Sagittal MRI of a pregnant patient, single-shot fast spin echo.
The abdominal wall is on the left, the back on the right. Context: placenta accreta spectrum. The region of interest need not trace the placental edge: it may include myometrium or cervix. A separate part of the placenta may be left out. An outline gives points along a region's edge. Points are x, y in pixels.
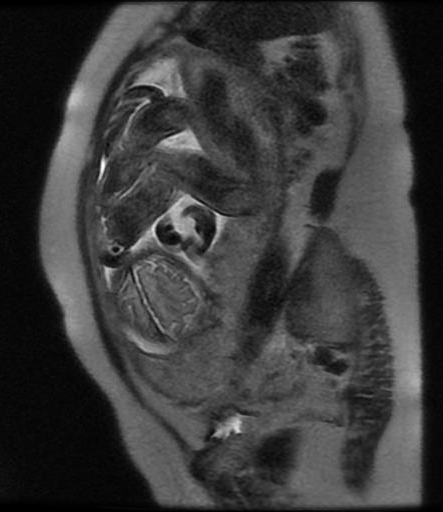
The placental region of interest fills about 6% of the picture.
Placental region of interest: outline 233,66 258,78 271,99 282,143 283,203 241,308 231,384 208,401 187,405 146,382 128,340 149,354 179,356 207,330 214,313 207,274 214,250 229,226 265,207 269,180.